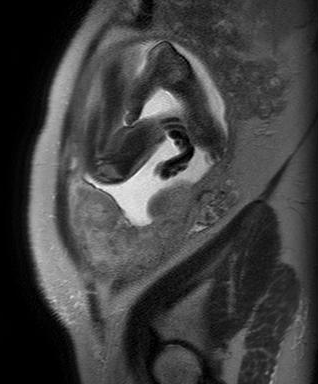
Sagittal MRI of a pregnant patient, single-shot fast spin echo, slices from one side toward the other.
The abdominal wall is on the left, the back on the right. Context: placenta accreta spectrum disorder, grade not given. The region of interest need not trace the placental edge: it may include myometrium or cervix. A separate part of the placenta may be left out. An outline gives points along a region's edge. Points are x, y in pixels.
Image 1: placenta accreta region of interest, outline 72,178 109,197 126,222 141,230 154,220 150,201 158,192 193,183 199,196 198,226 172,255 131,282 96,275 71,243 65,180.
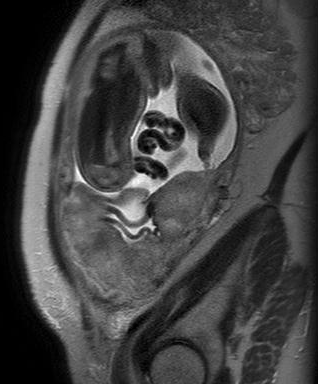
Image 2: region of interest, outline 235,163 210,220 145,302 114,308 87,295 55,239 53,211 64,189 83,192 129,247 146,236 161,240 155,200 165,185 188,172 213,172.
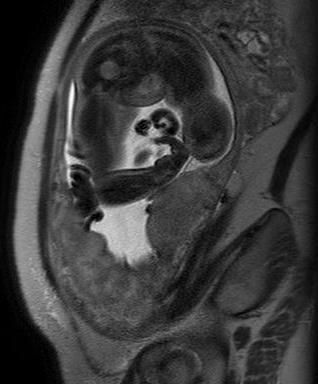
Image 3: region of interest, outline 228,162 235,162 212,212 154,296 140,332 111,334 85,320 62,292 49,265 46,221 54,197 64,189 80,226 97,236 120,271 134,273 156,260 149,217 163,190 189,172.
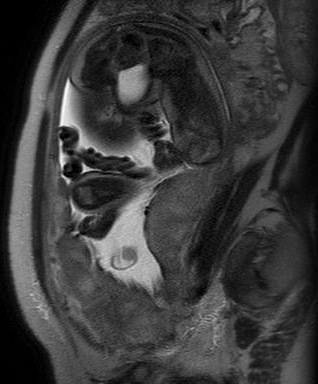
Image 4: region of interest, outline 232,163 193,230 184,270 192,307 186,330 164,350 142,353 108,349 90,340 59,303 48,278 46,245 51,235 57,230 74,234 87,246 89,264 98,274 160,310 166,305 168,276 146,234 148,207 163,185 179,174.
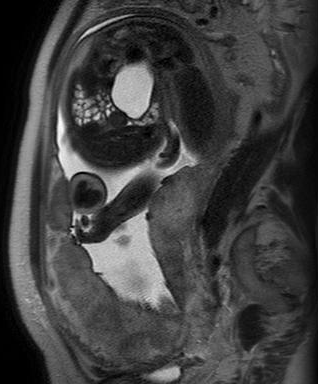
Image 5: region of interest, outline 198,167 214,172 198,229 218,309 211,340 147,367 94,361 54,318 43,284 43,209 53,179 61,175 68,201 68,236 86,254 88,268 116,303 177,317 180,307 157,253 148,214 155,192 170,176.
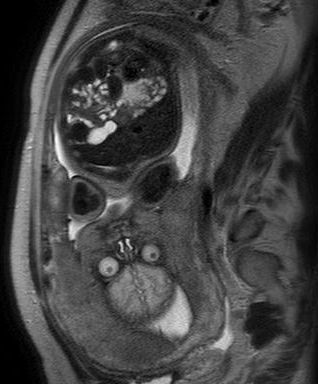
Image 6: region of interest, outline 193,180 199,180 200,236 224,291 225,316 216,338 200,342 174,361 144,370 123,372 98,364 72,343 53,311 51,260 57,246 65,235 81,268 98,284 106,304 125,327 179,345 189,335 194,312 162,216 166,203.
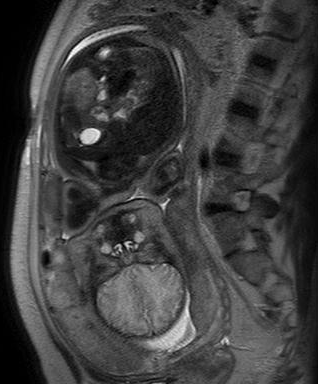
Image 7: region of interest, outline 187,183 194,185 197,227 228,295 228,327 213,345 163,376 118,379 95,370 62,337 55,320 48,299 54,252 64,241 82,296 112,333 127,336 151,352 182,351 194,340 196,324 190,279 170,222 169,202.
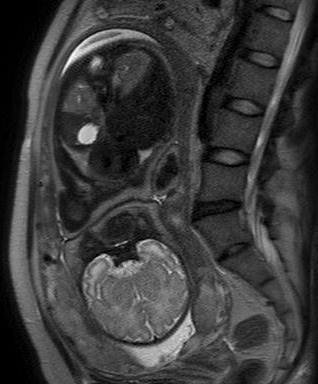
Image 8: region of interest, outline 182,186 187,191 187,220 200,238 227,294 225,333 221,345 231,363 224,376 215,383 106,376 82,362 64,338 45,300 58,246 63,268 92,331 126,353 143,369 175,362 195,332 194,305 198,296 185,243 163,215 166,196.
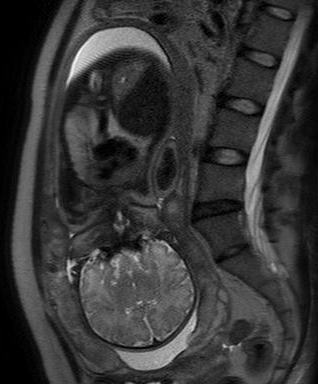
Image 9: region of interest, outline 178,192 185,203 188,225 223,285 229,305 223,336 212,356 186,374 173,377 93,374 83,364 51,300 62,271 85,329 133,370 153,372 163,369 185,349 195,331 200,306 198,284 181,244 162,213 170,197.
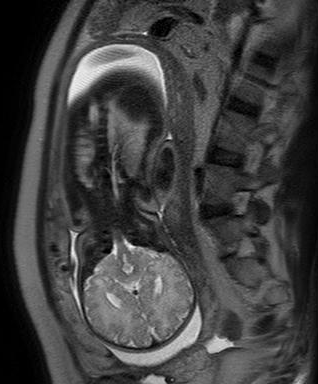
Image 10: region of interest, outline 179,193 188,198 214,287 215,322 209,336 204,344 163,369 150,370 138,377 97,373 83,357 66,328 53,297 44,228 52,202 55,196 58,214 67,228 68,283 82,323 95,341 122,365 146,368 156,367 178,358 200,337 203,316 197,296 196,279 187,257 164,219 170,202.
The region is largest on image 5.